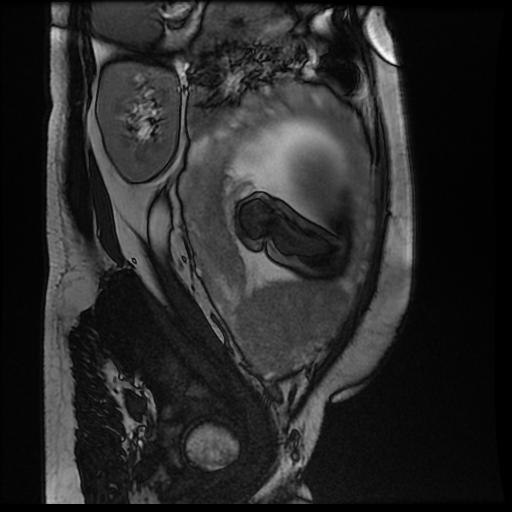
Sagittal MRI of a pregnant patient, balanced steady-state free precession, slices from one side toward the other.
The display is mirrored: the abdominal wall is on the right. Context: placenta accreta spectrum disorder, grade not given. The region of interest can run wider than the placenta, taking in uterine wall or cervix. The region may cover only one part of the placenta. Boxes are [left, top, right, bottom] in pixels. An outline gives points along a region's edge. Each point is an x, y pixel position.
Image 1: placental region of interest, outline 237,131 198,140 180,171 179,206 204,287 230,327 240,359 261,375 289,373 315,355 347,296 339,282 286,280 247,296 223,202 224,161.
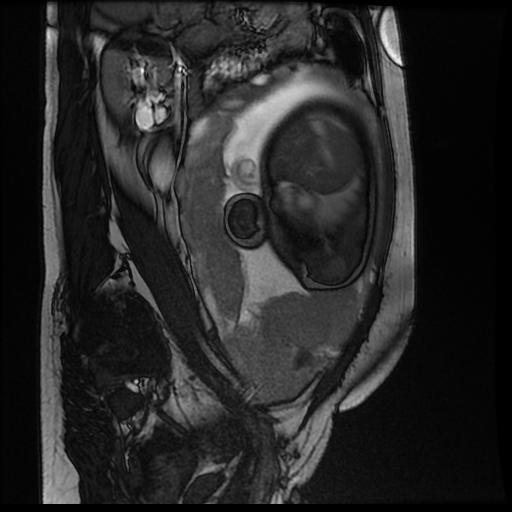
Image 2: region of interest, outline 237,102 210,114 194,134 181,167 178,204 191,271 209,321 238,387 258,405 293,398 345,347 369,282 332,293 293,294 265,303 257,318 238,322 237,250 223,236 218,205 223,180 220,148.
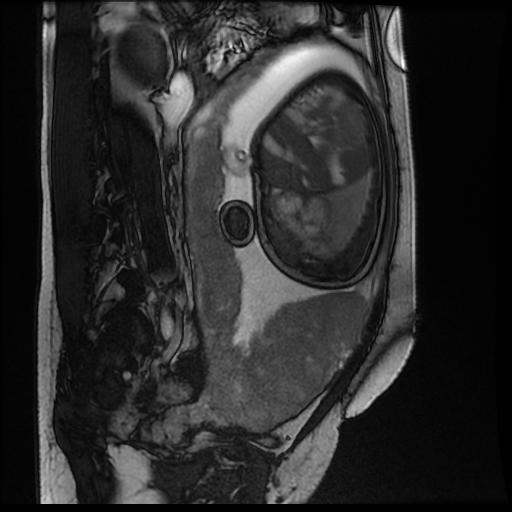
Image 3: region of interest, outline 221,111 187,124 181,165 188,264 208,366 204,396 219,423 250,433 274,429 324,385 364,329 366,303 355,291 297,302 263,326 253,355 232,339 239,270 217,225.
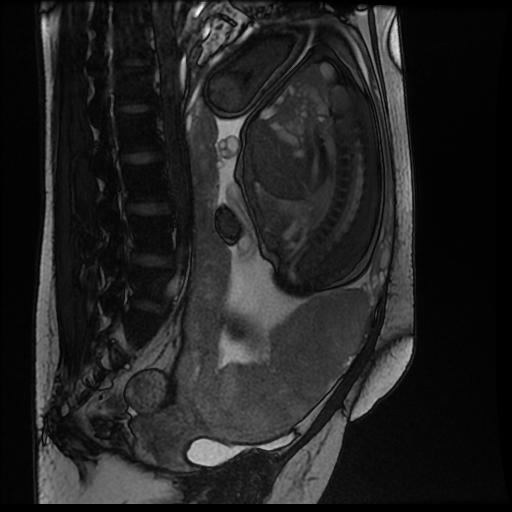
Image 4: region of interest, outline 202,102 186,139 193,254 179,356 168,404 137,426 152,457 207,436 237,443 289,433 353,362 373,306 368,292 312,298 273,332 272,358 218,373 229,253 214,229 216,131.
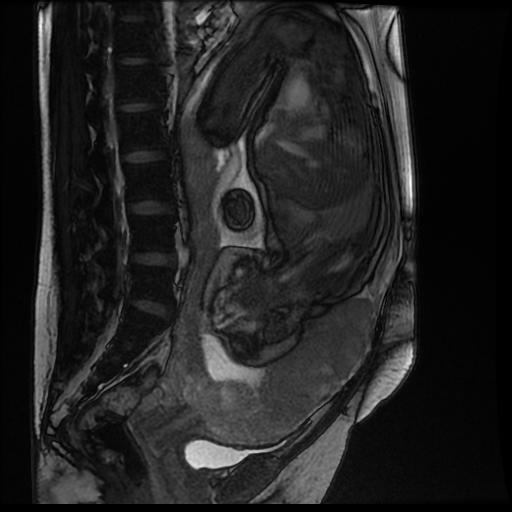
Image 5: region of interest, outline 193,112 179,125 176,146 189,213 177,346 131,421 143,446 162,454 199,438 227,445 276,442 352,372 374,320 369,299 327,315 269,367 257,397 243,385 211,379 196,328 218,235 210,211 215,171.
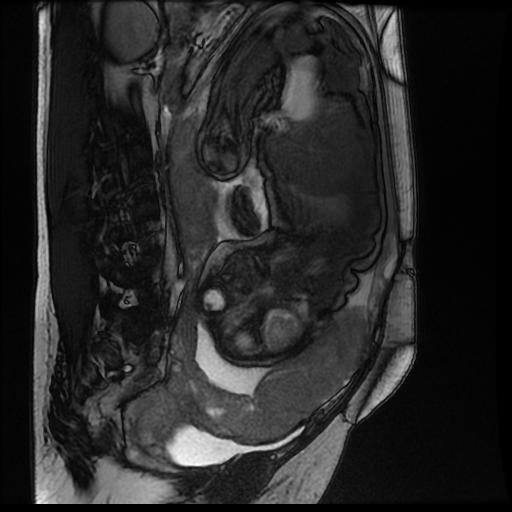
Image 6: region of interest, outline 197,110 170,140 174,224 185,287 173,314 167,384 151,388 123,411 123,437 142,448 190,423 238,443 254,445 281,439 339,391 367,342 366,308 354,308 319,330 298,353 264,378 251,396 206,378 195,358 195,299 198,277 216,242 211,220 216,194 198,167.
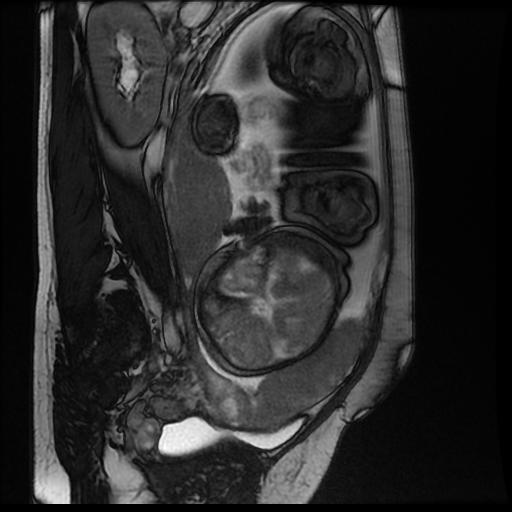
Image 7: region of interest, outline 187,94 173,113 164,212 184,289 193,361 214,422 263,433 304,416 326,399 346,376 362,342 353,322 342,323 313,352 269,378 256,396 224,378 203,357 192,312 192,282 220,236 233,203 217,160 203,154 187,138.
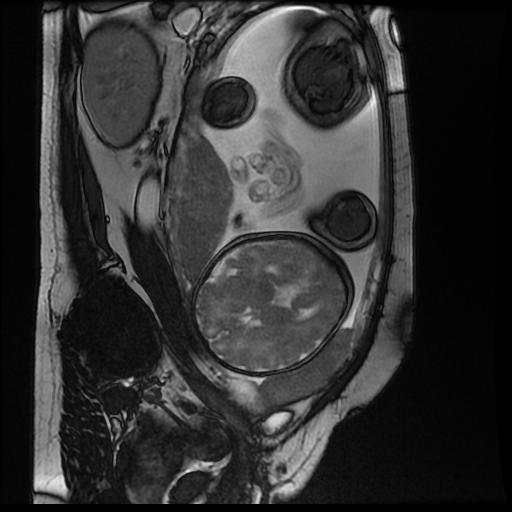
Image 8: region of interest, outline 192,119 177,125 168,160 162,231 196,347 214,379 256,414 307,397 333,378 349,329 311,361 254,384 231,375 210,358 195,329 195,293 207,256 230,212 232,186.
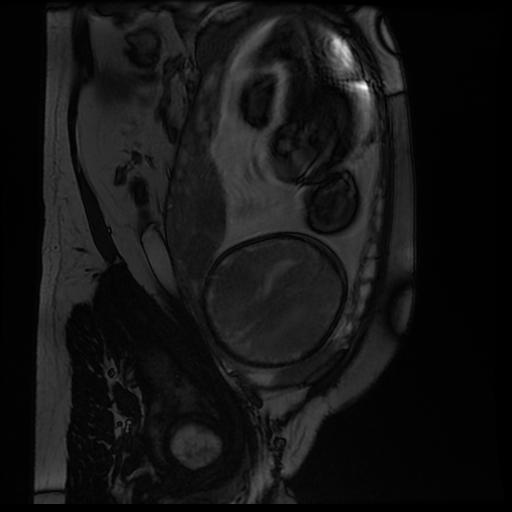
Image 9: region of interest, box [164, 147, 223, 279].